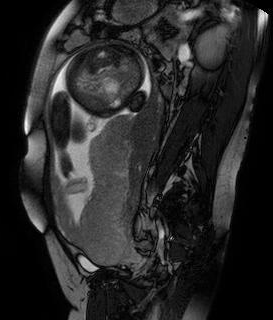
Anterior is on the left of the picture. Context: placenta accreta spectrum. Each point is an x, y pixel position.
Sagittal MRI of a pregnant patient, balanced SSFP.
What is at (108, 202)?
Placenta.
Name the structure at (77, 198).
Amniotic fluid.
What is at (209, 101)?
Iliopsoas muscle.
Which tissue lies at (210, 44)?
Maternal kidney.
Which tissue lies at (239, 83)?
Paraspinal muscle.